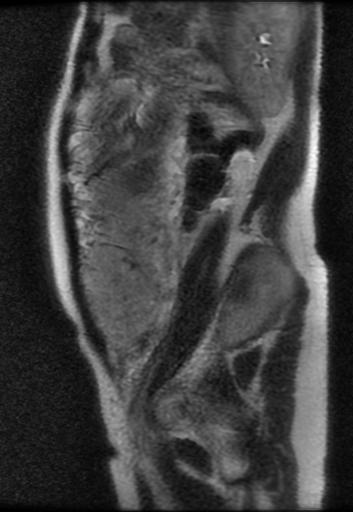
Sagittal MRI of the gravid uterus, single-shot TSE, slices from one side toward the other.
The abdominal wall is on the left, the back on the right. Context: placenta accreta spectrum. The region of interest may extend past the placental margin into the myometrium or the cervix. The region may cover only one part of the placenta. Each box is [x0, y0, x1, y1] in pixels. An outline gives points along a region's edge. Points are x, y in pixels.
Image 1: region of interest for placenta accreta, box [77, 169, 178, 347].
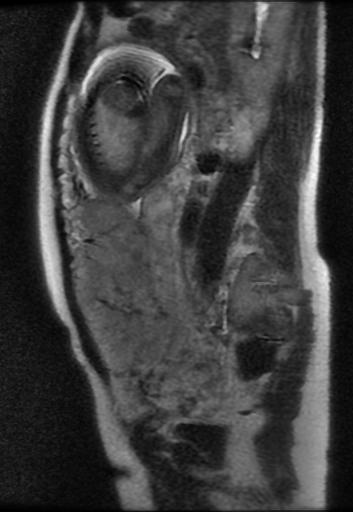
Image 2: region of interest, outline 191,131 196,168 181,215 181,250 208,332 225,342 229,363 226,392 208,411 166,410 110,372 72,276 78,260 69,230 71,213 84,200 105,199 139,220 147,193 180,162.
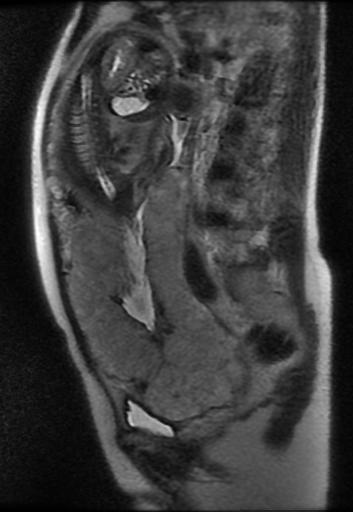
Image 3: region of interest, outline 168,170 188,180 187,284 242,349 244,370 235,403 177,421 161,419 112,385 77,322 66,272 66,238 74,223 119,227 132,271 122,305 147,333 154,328 145,217 158,178.
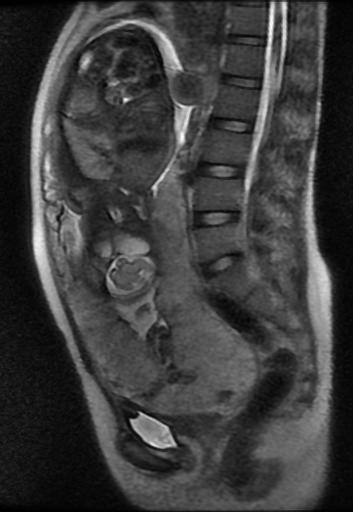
Image 4: region of interest, outline 184,152 185,215 203,295 253,351 253,379 240,405 217,421 155,417 100,373 48,244 50,216 72,236 80,272 157,356 167,354 169,326 154,300 160,277 153,212 156,184.
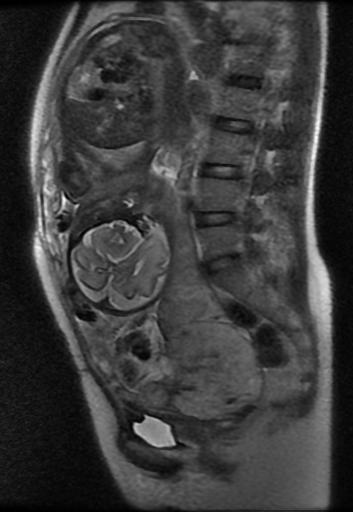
Image 5: region of interest, outline 176,186 186,194 192,244 203,275 222,314 248,333 258,362 259,392 247,412 200,418 163,415 131,401 117,388 140,391 158,385 173,372 174,352 161,305 174,240 169,198.
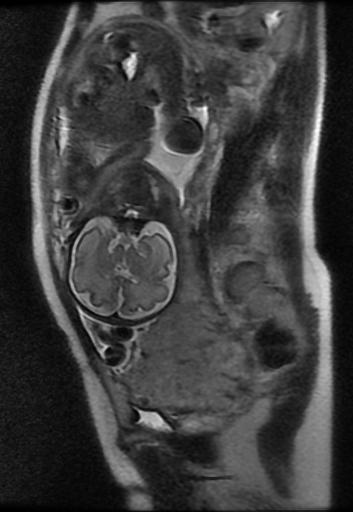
Image 6: region of interest, outline 209,113 218,137 206,208 209,272 224,315 249,357 251,398 233,411 197,410 185,420 168,421 123,385 121,372 138,367 139,341 178,294 184,276 185,197 196,173.
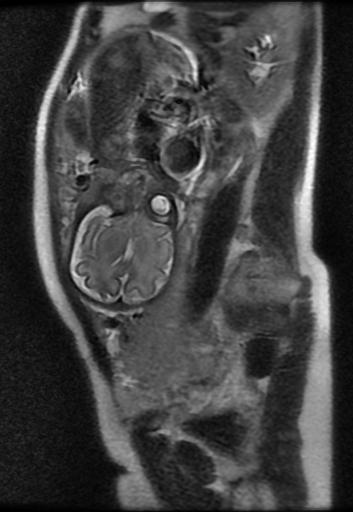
Image 7: region of interest, outline 185,221 190,241 178,302 211,320 228,363 214,382 195,383 176,401 158,406 111,382 114,355 91,310 106,319 137,318 153,305 173,279 175,231.
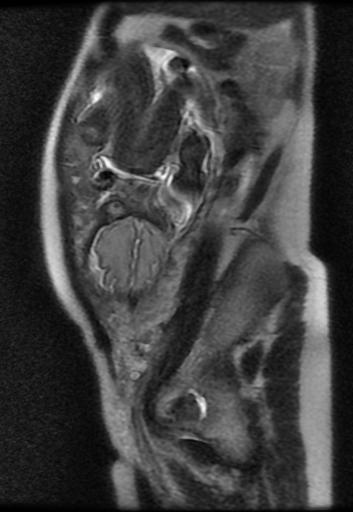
Image 8: region of interest, outline 186,234 186,248 173,279 175,304 144,357 127,355 111,342 90,293 115,303 134,303 167,268 177,241.
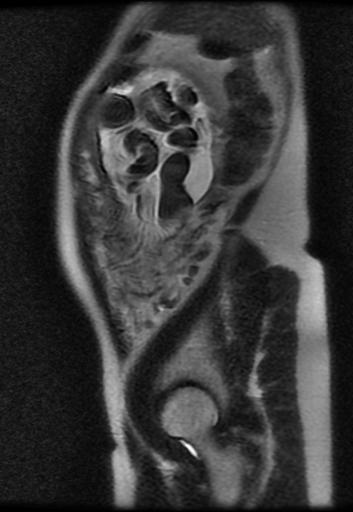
Image 9: region of interest, outline 104,196 119,206 126,246 150,256 183,235 198,208 203,235 173,284 150,295 111,283 104,255.